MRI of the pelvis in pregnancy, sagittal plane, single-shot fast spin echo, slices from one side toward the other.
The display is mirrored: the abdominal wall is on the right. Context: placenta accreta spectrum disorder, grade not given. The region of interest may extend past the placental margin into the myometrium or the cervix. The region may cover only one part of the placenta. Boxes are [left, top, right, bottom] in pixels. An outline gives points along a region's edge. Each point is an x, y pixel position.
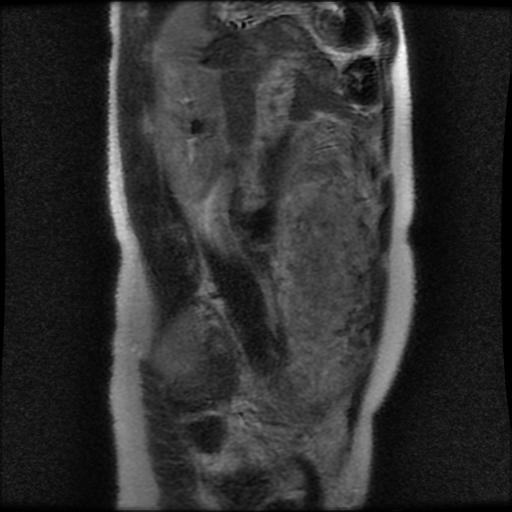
Image 1: placental region of interest, box [279, 134, 377, 399].
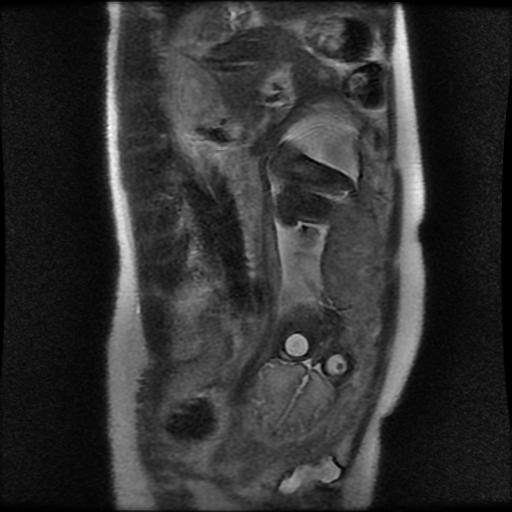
Image 2: region of interest, outline 371,145 362,145 364,175 359,202 330,234 324,259 333,292 358,343 362,364 358,387 341,414 293,448 263,451 228,436 219,476 234,489 249,488 267,472 291,463 317,464 340,440 378,370 391,168 389,148.
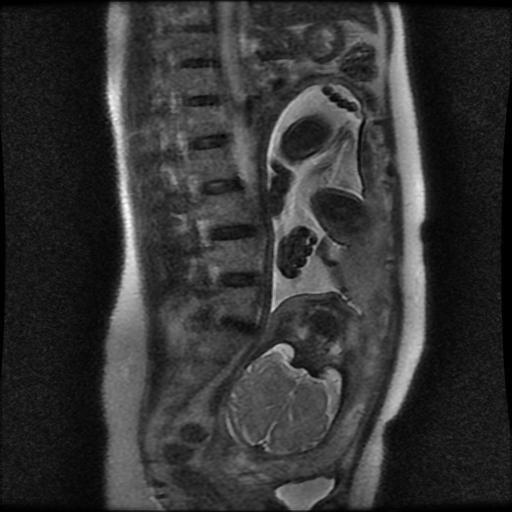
Image 3: region of interest, outline 365,118 371,229 348,257 348,264 355,293 367,309 367,326 363,351 337,428 331,440 316,454 287,464 253,463 236,455 219,429 207,451 207,464 223,478 243,484 270,485 322,473 344,455 373,398 390,354 394,327 393,238 387,150.
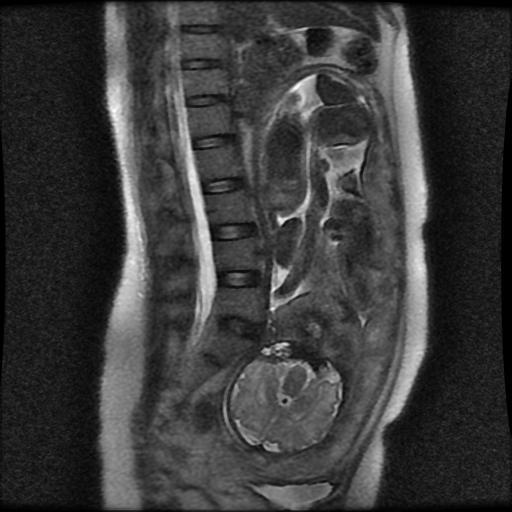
Image 4: region of interest, outline 382,120 376,138 367,150 366,165 372,180 373,209 378,223 382,289 372,313 367,351 349,415 327,445 305,457 259,464 229,450 241,466 267,472 279,479 313,477 326,470 348,446 380,386 400,300 400,206 393,146.
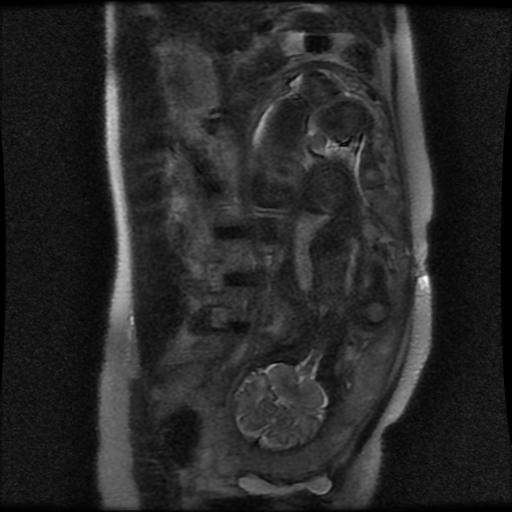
Image 5: region of interest, outline 379,125 364,155 363,180 395,257 398,306 393,321 367,352 344,419 330,436 305,453 265,456 226,434 239,458 261,475 293,475 317,467 338,452 372,404 403,328 411,283 407,209 399,159 386,129.
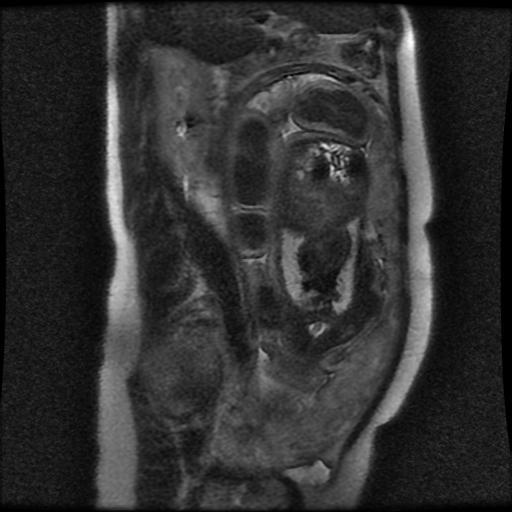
Image 6: region of interest, outline 384,118 372,135 376,174 373,210 384,226 388,266 388,300 377,332 313,403 265,412 237,407 262,447 285,463 309,463 353,426 382,375 397,330 404,289 402,240 393,151.
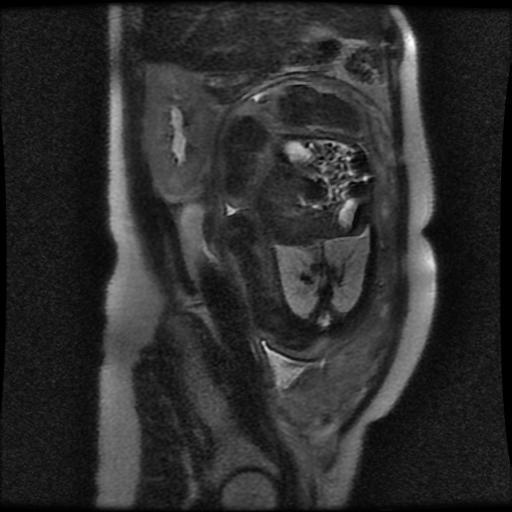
Image 7: region of interest, outline 369,110 380,177 384,236 378,316 363,342 339,369 308,373 297,387 268,396 277,417 285,423 311,424 323,420 366,375 386,342 402,248 395,203 394,151 387,119.
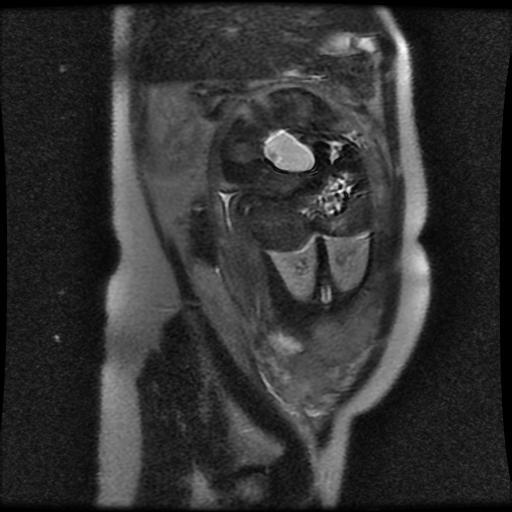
Image 8: region of interest, outline 361,137 381,221 376,291 360,315 331,335 322,349 287,357 255,348 262,374 278,389 284,403 321,406 336,396 360,367 377,336 391,222 379,159 371,143.
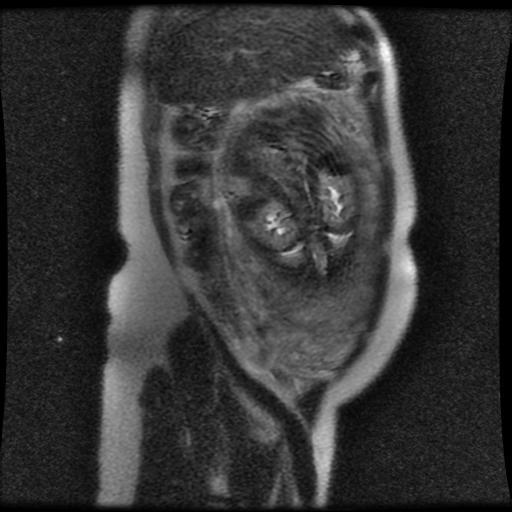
Image 9: region of interest, outline 364,160 362,235 354,264 337,282 273,282 243,256 222,219 222,252 233,293 276,358 293,373 320,371 353,343 366,318 377,285 380,220.
The region is largest on image 1.